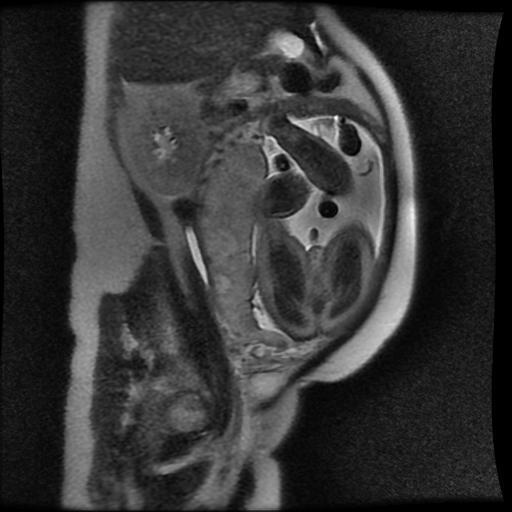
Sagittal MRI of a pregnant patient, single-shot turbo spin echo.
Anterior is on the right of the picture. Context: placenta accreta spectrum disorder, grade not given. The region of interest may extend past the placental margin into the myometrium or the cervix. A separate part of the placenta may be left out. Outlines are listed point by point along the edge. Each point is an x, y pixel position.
The region of interest for placenta accreta is at most about 25% as thick as it is long. It takes up about 5% of the picture's area.
Region of interest for placenta accreta: outline (249, 113) (220, 135) (205, 158) (196, 200) (200, 245) (223, 334) (237, 362) (288, 368) (317, 349) (321, 341) (290, 340) (260, 328) (253, 312) (247, 244) (265, 164) (259, 128).